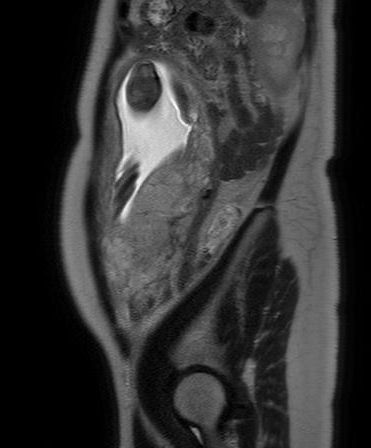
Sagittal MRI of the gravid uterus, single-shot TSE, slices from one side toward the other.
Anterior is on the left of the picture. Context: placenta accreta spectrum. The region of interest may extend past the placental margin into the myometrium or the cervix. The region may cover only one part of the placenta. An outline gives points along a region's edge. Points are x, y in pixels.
Image 1: placenta accreta region of interest, outline (190, 158) (215, 158) (217, 165) (188, 260) (168, 302) (133, 318) (122, 314) (103, 276) (103, 233) (113, 224) (127, 228) (144, 184) (164, 166).
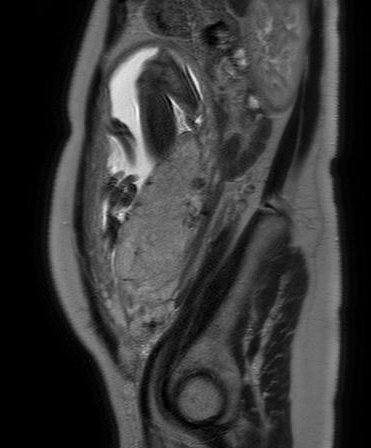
Image 2: region of interest, outline (187, 131) (212, 144) (215, 201) (181, 300) (162, 333) (131, 344) (116, 334) (108, 317) (121, 287) (121, 240) (152, 174) (179, 150).
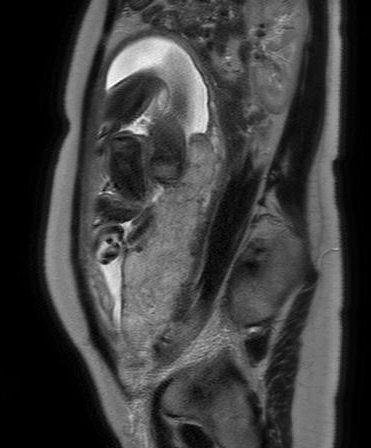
Image 3: region of interest, outline (221, 129) (225, 167) (182, 317) (159, 354) (137, 360) (123, 335) (126, 249) (143, 242) (159, 202) (185, 180) (191, 142).
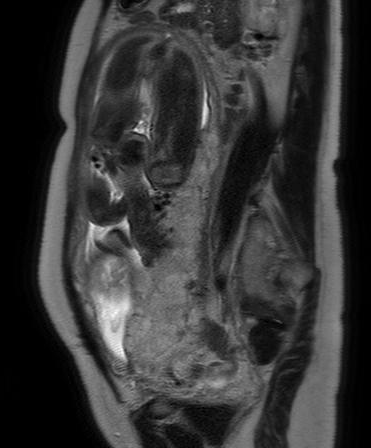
Image 4: region of interest, outline (209, 126) (219, 141) (209, 192) (197, 370) (180, 382) (152, 380) (123, 351) (136, 273) (175, 249) (170, 211) (191, 179).
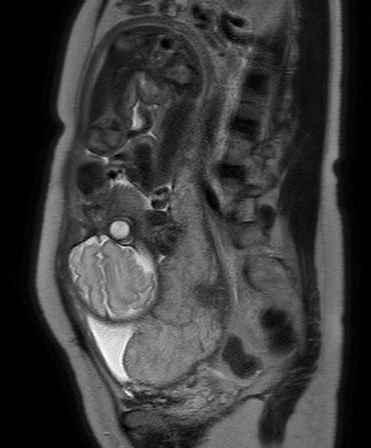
Image 5: region of interest, outline (193, 147) (198, 148) (198, 189) (207, 233) (223, 281) (223, 338) (211, 362) (191, 382) (166, 390) (153, 389) (125, 371) (125, 353) (138, 329) (155, 314) (161, 299) (162, 267) (184, 241) (171, 212) (171, 197) (176, 177).
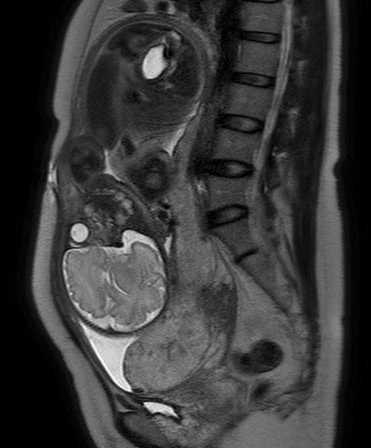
Image 6: region of interest, outline (195, 117) (189, 186) (208, 238) (224, 258) (235, 307) (219, 371) (247, 383) (235, 404) (216, 411) (159, 401) (134, 390) (126, 373) (132, 345) (151, 336) (174, 304) (176, 245) (169, 190) (177, 177) (174, 150).
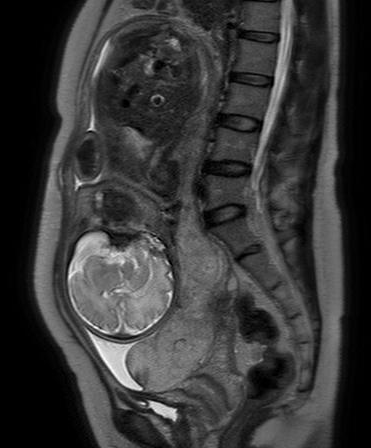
Image 7: region of interest, outline (207, 116) (207, 141) (191, 193) (196, 218) (209, 240) (223, 248) (231, 268) (235, 305) (229, 362) (239, 380) (236, 405) (223, 420) (211, 421) (183, 402) (154, 394) (127, 369) (130, 350) (153, 343) (177, 311) (184, 160).
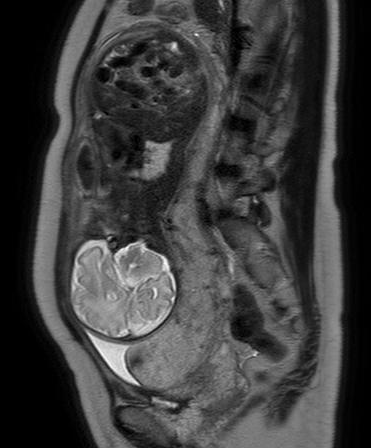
Image 8: region of interest, outline (215, 97) (220, 100) (222, 113) (201, 204) (226, 261) (229, 319) (223, 343) (206, 361) (181, 383) (161, 391) (139, 383) (129, 372) (127, 356) (134, 347) (156, 338) (174, 321) (184, 297) (182, 268) (169, 239) (166, 215) (184, 182) (190, 146).
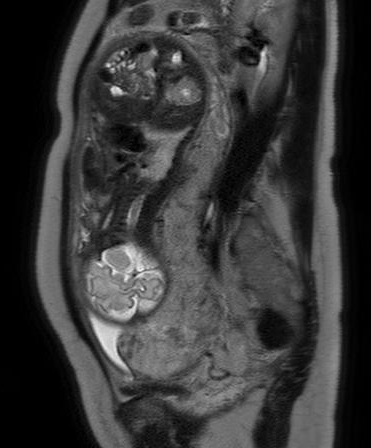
Image 9: region of interest, outline (215, 77) (231, 122) (226, 151) (208, 180) (200, 229) (220, 328) (199, 365) (176, 381) (153, 381) (122, 358) (119, 343) (128, 329) (159, 314) (171, 293) (160, 221) (205, 121).
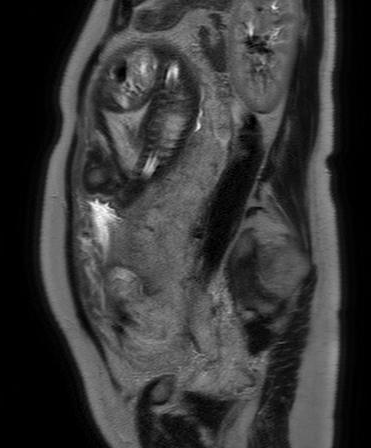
Image 10: region of interest, outline (214, 84) (228, 114) (223, 174) (199, 222) (192, 288) (175, 350) (142, 364) (127, 357) (122, 344) (125, 334) (150, 320) (154, 308) (152, 293) (135, 267) (130, 235) (202, 134) (205, 101).
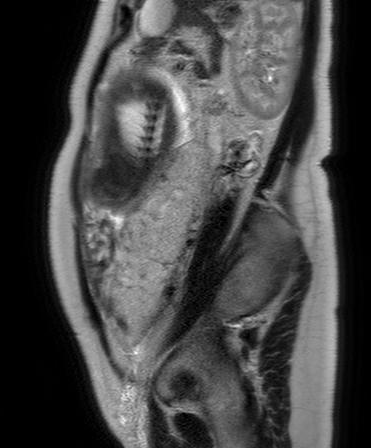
Image 11: region of interest, outline (214, 100) (224, 126) (205, 214) (157, 321) (137, 337) (111, 318) (100, 291) (113, 271) (126, 223) (152, 195) (172, 155) (198, 133).